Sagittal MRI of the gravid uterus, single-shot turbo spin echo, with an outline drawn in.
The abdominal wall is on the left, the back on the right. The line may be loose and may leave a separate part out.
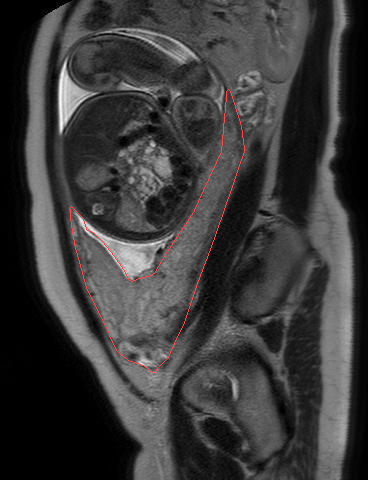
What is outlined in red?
The placenta accreta region of interest. It spans about 60% of the picture's height. It fills about 7% of the picture.